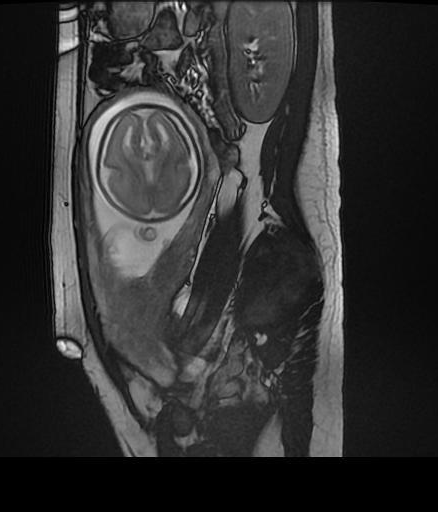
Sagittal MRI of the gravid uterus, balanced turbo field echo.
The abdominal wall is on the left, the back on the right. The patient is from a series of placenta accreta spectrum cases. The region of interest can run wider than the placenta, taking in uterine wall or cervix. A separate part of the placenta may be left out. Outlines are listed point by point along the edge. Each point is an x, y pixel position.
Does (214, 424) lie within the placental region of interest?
No, it is outside.
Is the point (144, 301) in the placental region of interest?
Yes, it lies within the region.
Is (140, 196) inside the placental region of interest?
No, it lies outside the region.
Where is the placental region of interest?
Placental region of interest: outline 210,202 187,273 166,315 166,341 173,351 174,373 165,384 119,349 108,332 96,292 87,221 116,267 133,278 155,265.